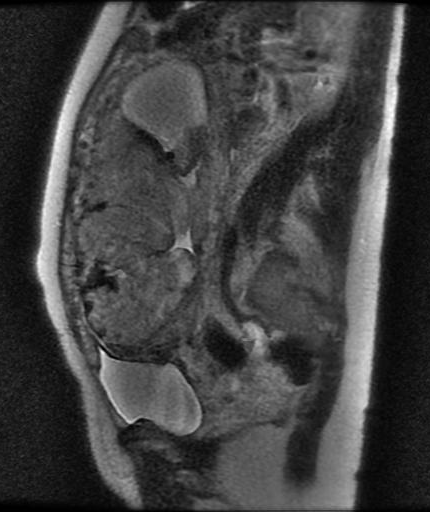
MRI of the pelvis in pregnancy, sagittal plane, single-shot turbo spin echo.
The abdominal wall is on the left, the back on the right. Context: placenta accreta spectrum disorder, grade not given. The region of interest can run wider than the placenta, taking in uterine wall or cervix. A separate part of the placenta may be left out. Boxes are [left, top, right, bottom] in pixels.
{"placental region of interest": "box [65, 102, 199, 362]"}
The region spans about 50% of the picture's height.